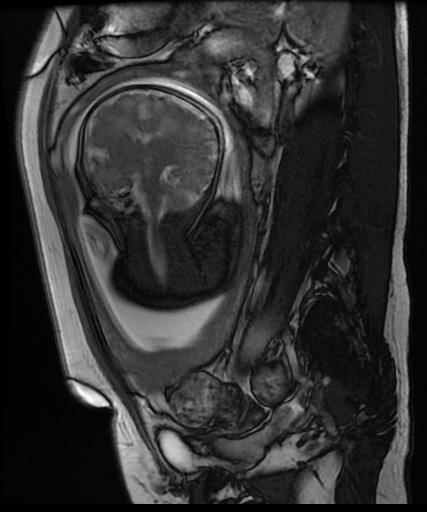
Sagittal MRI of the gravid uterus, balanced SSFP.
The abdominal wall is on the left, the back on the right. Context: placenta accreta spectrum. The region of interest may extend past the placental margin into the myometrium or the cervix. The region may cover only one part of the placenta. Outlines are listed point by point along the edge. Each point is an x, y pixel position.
Region of interest for placenta accreta: outline 64,172 75,197 79,243 107,318 119,338 145,353 191,347 215,318 233,282 242,249 245,185 250,193 254,208 252,249 243,297 229,342 205,365 162,391 139,391 127,382 107,345 86,294 56,196 56,179.
Measurements: From top to bottom the region covers roughly 45% of the picture. It takes up about 4% of the picture's area.